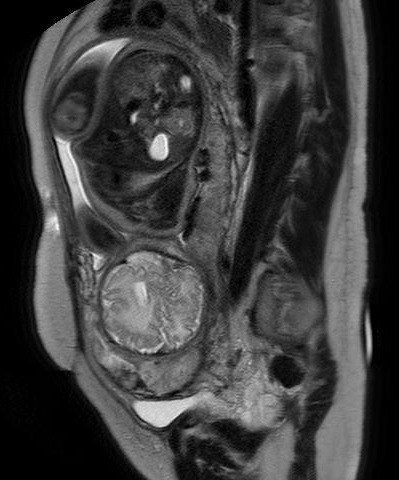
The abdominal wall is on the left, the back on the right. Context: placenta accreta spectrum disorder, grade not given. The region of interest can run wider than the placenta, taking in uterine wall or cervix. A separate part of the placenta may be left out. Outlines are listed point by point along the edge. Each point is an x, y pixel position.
MRI of the pelvis in pregnancy, sagittal plane, single-shot TSE.
- The region of interest for placenta accreta fills about 6% of the picture.
Position of the region of interest for placenta accreta: outline (214, 95) (225, 111) (238, 169) (232, 211) (217, 244) (226, 379) (174, 398) (137, 396) (119, 386) (93, 358) (82, 330) (79, 263) (99, 326) (113, 349) (134, 358) (174, 358) (196, 345) (212, 317) (212, 297) (211, 286) (186, 241) (186, 233) (204, 188).